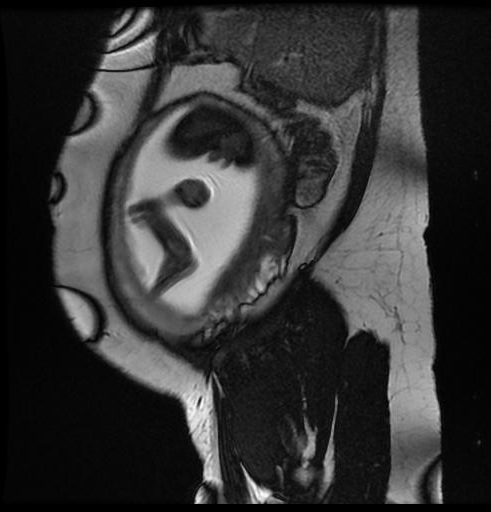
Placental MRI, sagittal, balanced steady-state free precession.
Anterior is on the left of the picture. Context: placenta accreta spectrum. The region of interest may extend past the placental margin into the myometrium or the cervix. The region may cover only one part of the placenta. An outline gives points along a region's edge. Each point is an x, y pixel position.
The region of interest for placenta accreta spans about 40% of the picture's height. It fills about 4% of the picture.
Position of the region of interest for placenta accreta: outline 251,116 267,123 278,148 284,175 279,208 267,251 249,289 228,316 217,324 193,332 175,333 137,314 117,281 110,231 113,180 119,157 135,137 162,117 136,149 127,185 121,229 129,266 141,287 161,303 180,313 191,315 202,309 215,283 240,251 252,225 259,159 257,137.